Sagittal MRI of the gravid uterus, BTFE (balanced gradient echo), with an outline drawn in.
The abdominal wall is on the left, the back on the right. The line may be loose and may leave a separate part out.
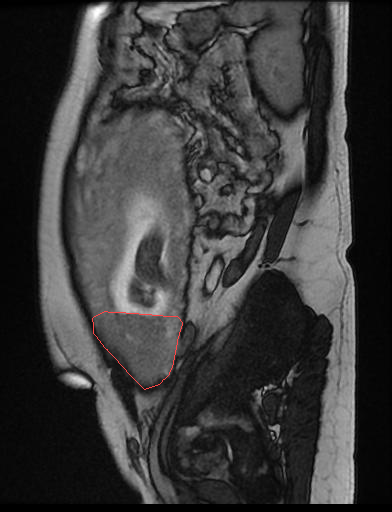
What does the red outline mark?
The region of interest for placenta accreta. It is at most about 65% as thick as it is long. From top to bottom the region covers roughly 15% of the picture.